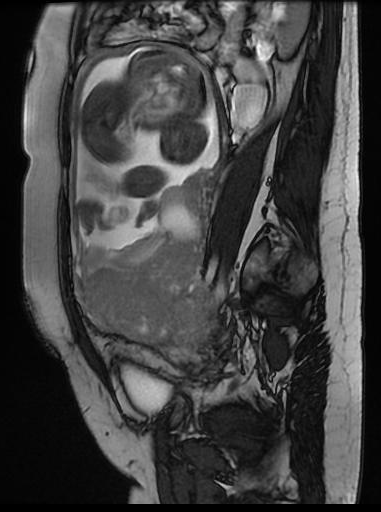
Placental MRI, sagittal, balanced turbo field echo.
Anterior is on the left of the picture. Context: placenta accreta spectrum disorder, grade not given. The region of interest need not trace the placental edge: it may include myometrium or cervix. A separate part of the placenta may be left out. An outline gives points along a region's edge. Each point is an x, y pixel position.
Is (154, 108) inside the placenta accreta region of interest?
No, it lies outside the region.
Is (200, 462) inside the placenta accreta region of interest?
No, it lies outside the region.
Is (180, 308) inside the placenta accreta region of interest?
Yes, it is inside.
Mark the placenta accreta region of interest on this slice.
Placenta accreta region of interest: outline 211,168 220,171 210,197 201,277 218,296 220,314 214,353 190,371 90,324 74,295 72,256 78,237 91,248 132,246 152,237 167,188.